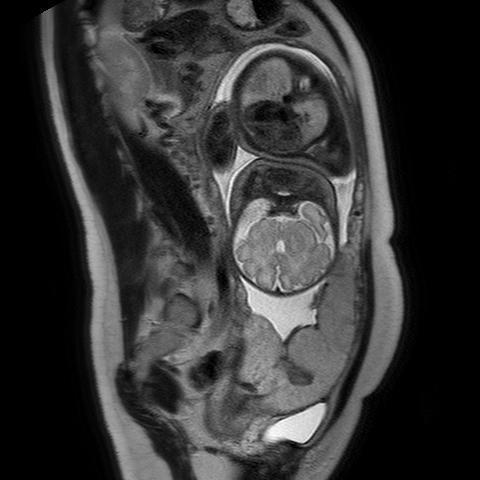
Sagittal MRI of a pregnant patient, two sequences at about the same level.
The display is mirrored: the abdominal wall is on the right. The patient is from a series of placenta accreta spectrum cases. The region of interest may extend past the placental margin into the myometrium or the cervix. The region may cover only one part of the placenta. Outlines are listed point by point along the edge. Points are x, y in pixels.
Image 1, single-shot turbo spin echo (ssh-TSE): region of interest for placenta accreta, outline 349,245 332,270 317,325 302,329 285,346 271,324 250,314 241,283 235,282 233,325 208,407 216,429 240,433 260,416 286,415 330,395 354,341 360,274.
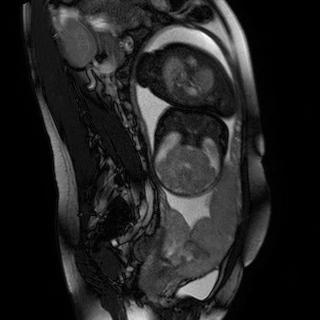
Image 2, BTFE (balanced gradient echo): region of interest, outline 231,159 225,166 223,181 212,192 214,214 196,221 191,240 181,216 159,211 156,240 138,269 141,290 157,294 171,280 201,275 230,251 242,199 238,161.